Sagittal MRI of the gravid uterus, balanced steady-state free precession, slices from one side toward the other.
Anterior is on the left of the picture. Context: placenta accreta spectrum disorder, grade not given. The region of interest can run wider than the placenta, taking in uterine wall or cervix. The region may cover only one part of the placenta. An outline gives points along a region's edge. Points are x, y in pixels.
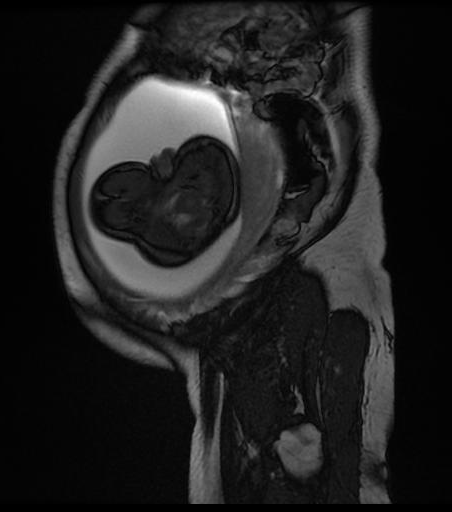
Image 1: placenta accreta region of interest, outline (227, 89) (245, 92) (252, 103) (254, 117) (267, 124) (277, 138) (280, 185) (266, 226) (243, 267) (237, 292) (213, 307) (179, 320) (171, 317) (172, 314) (195, 302) (216, 281) (239, 236) (244, 218) (241, 145).
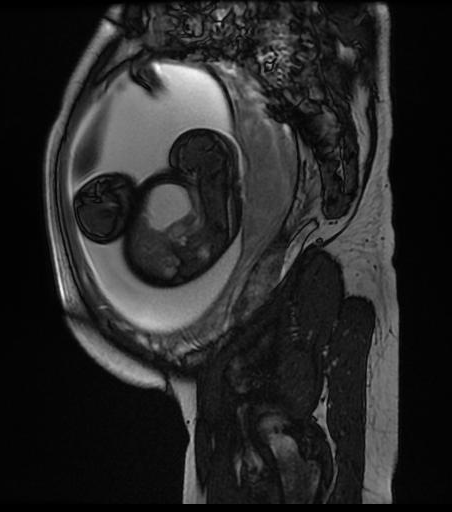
Image 2: region of interest, outline (217, 62) (249, 73) (262, 83) (268, 112) (291, 128) (299, 175) (287, 217) (250, 269) (226, 330) (209, 344) (189, 351) (184, 361) (172, 362) (161, 353) (146, 350) (135, 336) (175, 335) (188, 330) (222, 294) (245, 244) (246, 156) (231, 99) (211, 69).
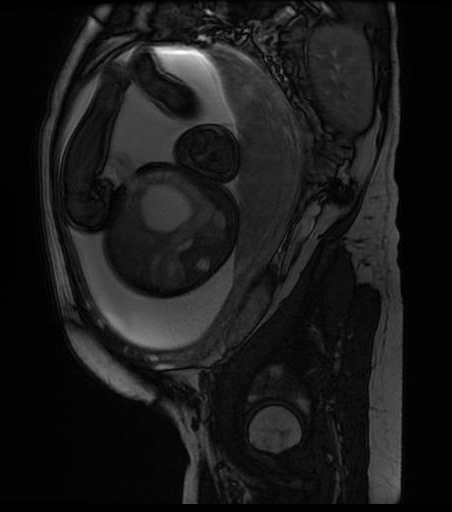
Image 3: region of interest, outline (217, 42) (251, 47) (301, 121) (296, 212) (223, 337) (198, 365) (158, 368) (147, 360) (148, 354) (174, 353) (197, 342) (214, 323) (234, 283) (243, 157) (238, 124) (210, 55).
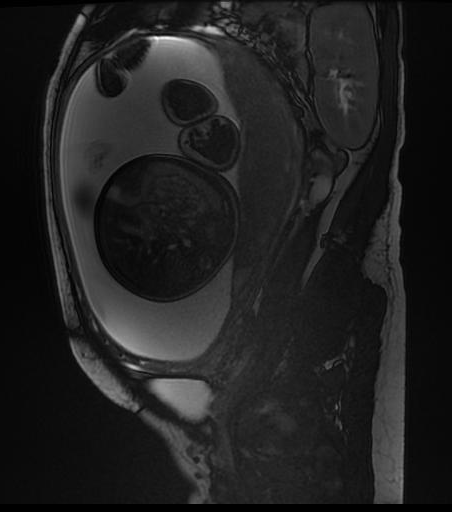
Image 4: region of interest, outline (215, 37) (250, 49) (273, 72) (301, 126) (307, 160) (295, 212) (248, 313) (239, 322) (241, 355) (227, 384) (188, 373) (214, 346) (230, 314) (234, 251) (242, 226) (240, 169) (246, 137) (224, 62) (208, 40).
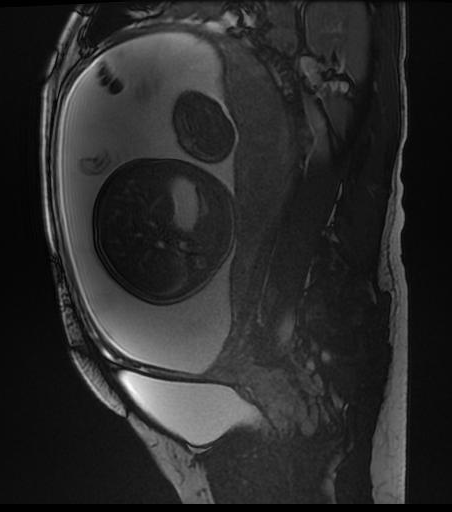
Image 5: region of interest, outline (220, 36) (252, 47) (286, 104) (294, 139) (295, 187) (262, 287) (259, 316) (264, 329) (292, 349) (318, 381) (317, 407) (309, 415) (273, 409) (245, 386) (202, 377) (217, 361) (233, 329) (231, 270) (240, 240) (235, 156) (241, 135) (228, 106) (226, 58).
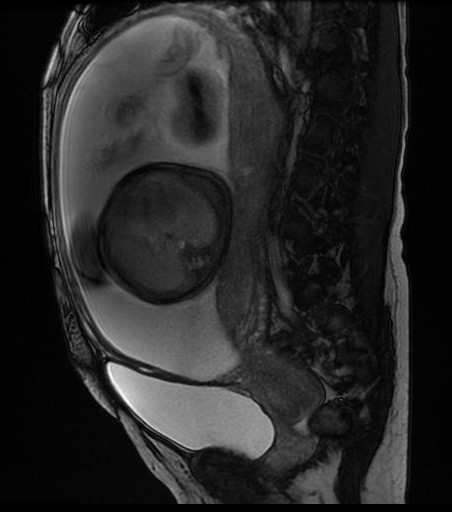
Image 6: region of interest, outline (193, 6) (213, 9) (236, 22) (268, 71) (280, 110) (280, 154) (262, 240) (269, 304) (266, 337) (278, 352) (310, 369) (321, 382) (322, 402) (298, 422) (285, 423) (240, 383) (217, 380) (245, 362) (220, 312) (218, 291) (235, 223) (232, 81) (228, 55) (217, 36) (203, 24) (180, 15).
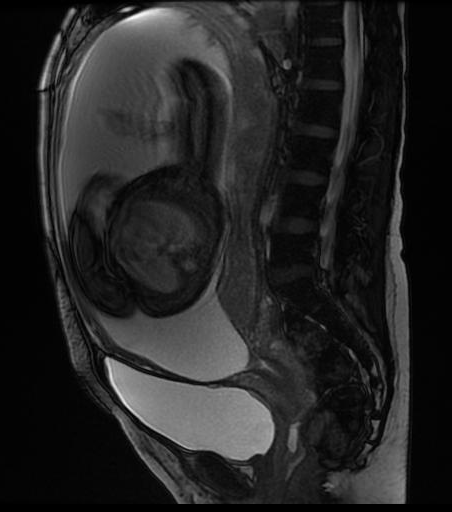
Image 7: region of interest, outline (191, 6) (240, 10) (270, 69) (277, 127) (260, 201) (263, 269) (283, 332) (312, 377) (315, 401) (298, 418) (289, 420) (253, 390) (222, 382) (241, 374) (251, 359) (244, 333) (216, 286) (225, 270) (234, 232) (228, 162) (235, 122) (235, 55).
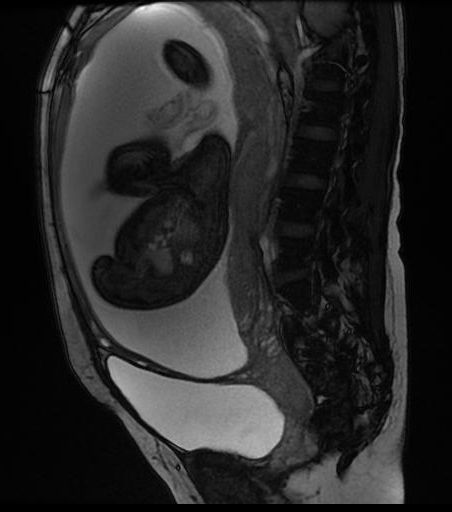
Image 8: region of interest, outline (238, 5) (260, 17) (272, 34) (279, 57) (278, 80) (287, 131) (259, 246) (262, 272) (282, 314) (278, 336) (314, 404) (309, 416) (299, 419) (252, 379) (251, 352) (243, 340) (230, 286) (235, 243) (231, 187) (241, 120) (234, 97) (232, 60) (216, 25) (206, 15).
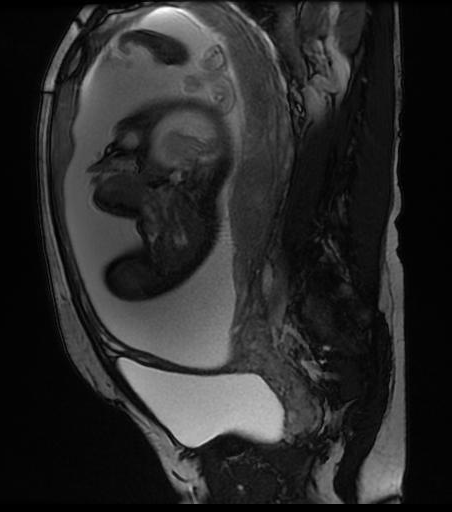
Image 9: region of interest, outline (207, 4) (237, 4) (269, 36) (287, 85) (295, 144) (277, 235) (262, 269) (269, 338) (290, 360) (290, 367) (278, 372) (256, 371) (236, 363) (234, 327) (240, 293) (234, 273) (232, 202) (247, 158) (248, 104) (228, 41) (196, 8).
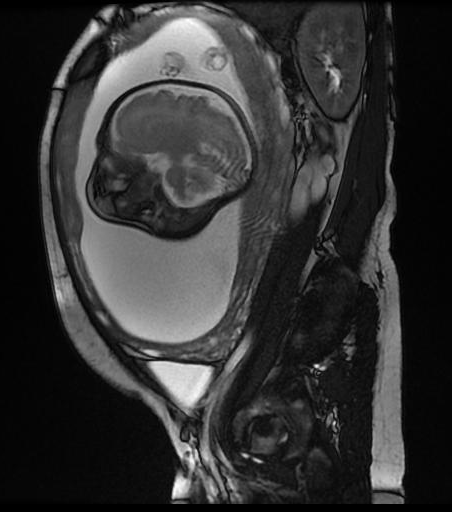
Image 10: region of interest, outline (204, 8) (224, 8) (246, 20) (279, 54) (283, 89) (292, 106) (297, 168) (241, 338) (225, 357) (188, 362) (153, 357) (137, 347) (141, 342) (173, 345) (202, 338) (228, 313) (248, 194) (259, 174) (262, 155) (262, 137) (238, 76) (236, 53) (202, 14).